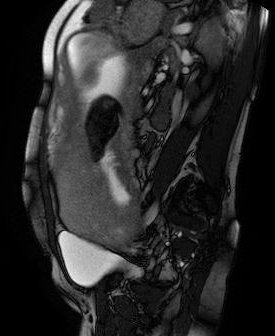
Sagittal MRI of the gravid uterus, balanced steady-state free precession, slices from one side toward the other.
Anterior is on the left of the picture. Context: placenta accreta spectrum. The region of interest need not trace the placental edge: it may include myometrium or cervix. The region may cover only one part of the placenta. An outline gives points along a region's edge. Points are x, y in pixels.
Image 1: region of interest for placenta accreta, outline 64,50 72,83 83,110 83,132 89,152 113,203 120,207 130,204 131,194 116,172 119,160 115,142 126,113 125,93 133,66 137,77 135,168 142,224 128,248 114,251 68,230 60,222 49,170 48,127 49,110.
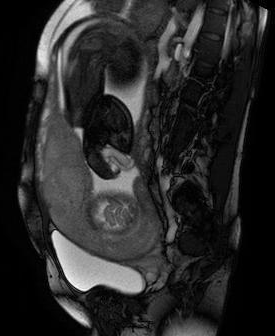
Image 2: region of interest, outline 55,108 77,136 89,173 89,190 82,213 89,229 112,239 122,240 134,235 144,218 142,204 135,192 135,182 137,177 145,181 161,216 162,225 161,235 153,247 139,257 126,261 114,260 90,252 61,232 49,216 39,196 35,171 36,146 39,126.
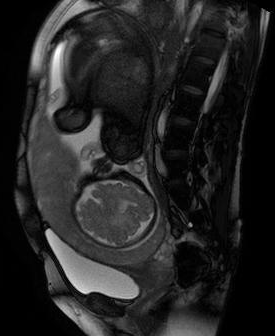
Image 3: region of interest, outline 42,115 46,116 54,132 76,157 69,202 76,230 88,243 104,250 130,251 147,243 157,229 163,210 174,244 170,277 150,288 140,285 123,268 96,260 70,246 47,223 39,210 30,183 27,162 31,123.
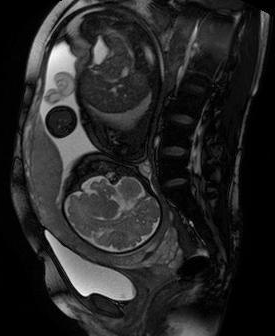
Image 4: region of interest, outline 37,112 40,113 43,130 54,144 61,161 56,205 65,224 93,250 112,257 126,257 140,251 154,238 163,215 162,197 178,233 181,257 177,270 168,280 153,289 145,287 119,269 79,255 40,221 29,197 23,164 23,129 26,119.
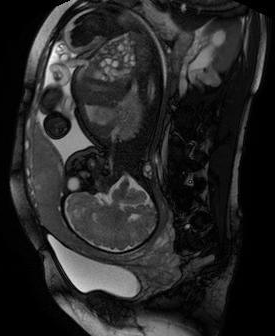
Image 5: region of interest, outline 34,122 55,147 61,158 59,216 64,226 74,237 96,250 119,256 134,253 144,248 151,241 162,219 159,199 153,182 157,181 166,207 171,214 174,229 172,243 176,261 172,270 167,273 152,265 138,263 125,265 94,259 64,244 40,224 27,191 26,180 24,136 27,127.
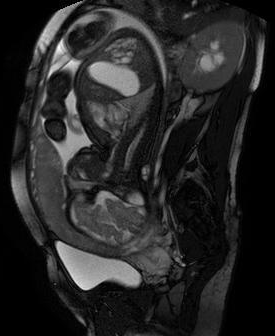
Image 6: region of interest, outline 38,120 42,133 53,145 59,156 62,170 59,204 67,224 81,237 104,247 119,248 131,245 132,254 110,257 84,251 63,240 50,229 30,192 30,145.
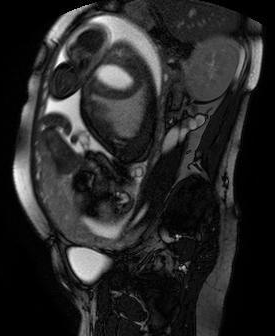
Image 7: region of interest, outline 38,138 43,141 54,167 69,182 71,201 76,215 87,229 98,238 112,239 114,241 113,246 100,247 73,243 57,228 38,190 34,160.
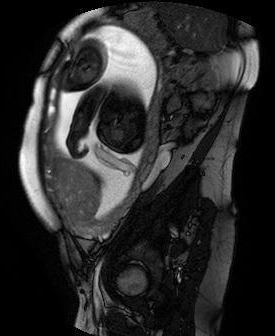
Image 8: region of interest, outline 55,159 79,164 98,178 99,204 84,229 72,229 48,193 44,176.
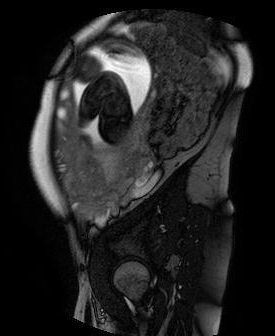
Image 9: region of interest, outline 71,109 79,140 99,161 106,177 105,206 90,221 72,207 61,188 55,158 56,130.
The region is largest on image 1.